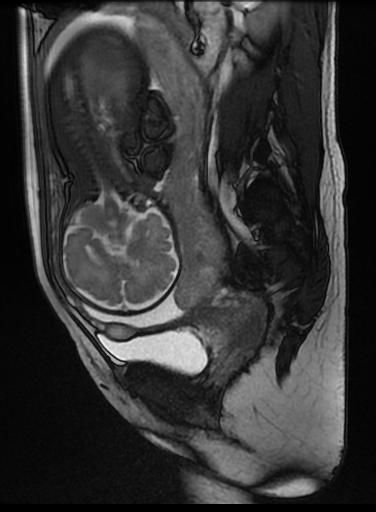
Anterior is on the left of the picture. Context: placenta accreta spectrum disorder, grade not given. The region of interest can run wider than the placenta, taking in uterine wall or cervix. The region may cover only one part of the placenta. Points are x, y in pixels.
MRI of the pelvis in pregnancy, sagittal plane.
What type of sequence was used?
Balanced steady-state free precession.
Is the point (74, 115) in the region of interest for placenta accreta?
No, it is outside.
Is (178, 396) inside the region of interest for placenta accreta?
No, it is outside.
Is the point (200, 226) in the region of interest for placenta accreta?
Yes.